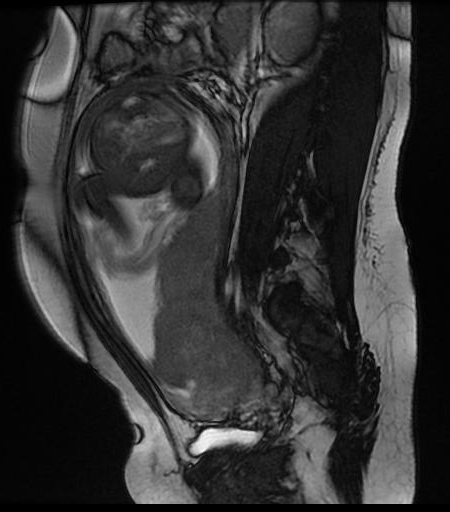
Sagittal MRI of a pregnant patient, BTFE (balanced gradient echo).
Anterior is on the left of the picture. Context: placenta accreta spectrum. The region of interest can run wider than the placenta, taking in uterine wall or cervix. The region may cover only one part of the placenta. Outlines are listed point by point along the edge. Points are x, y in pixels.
Position of the placental region of interest: outline 237,177 221,296 227,321 264,372 260,403 242,420 198,421 167,407 151,375 153,319 167,306 160,283 163,255 187,214.
- The region is at most about 40% as thick as it is long.
- It takes up about 7% of the picture's area.